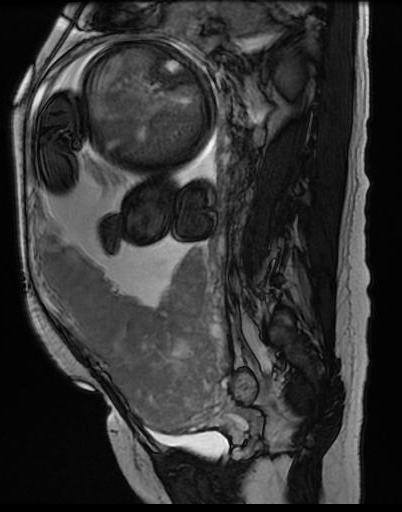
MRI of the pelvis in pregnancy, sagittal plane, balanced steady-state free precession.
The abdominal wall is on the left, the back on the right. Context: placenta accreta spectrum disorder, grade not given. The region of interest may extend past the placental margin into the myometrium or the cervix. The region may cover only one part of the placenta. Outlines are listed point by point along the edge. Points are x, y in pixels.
- The region of interest for placenta accreta fills about 13% of the picture.
Region of interest for placenta accreta: outline 35,212 56,216 63,249 80,250 119,297 136,298 141,309 159,314 161,297 174,287 189,254 206,252 212,241 218,247 234,365 229,390 236,406 263,414 254,436 236,443 212,428 169,434 140,423 41,299 28,241.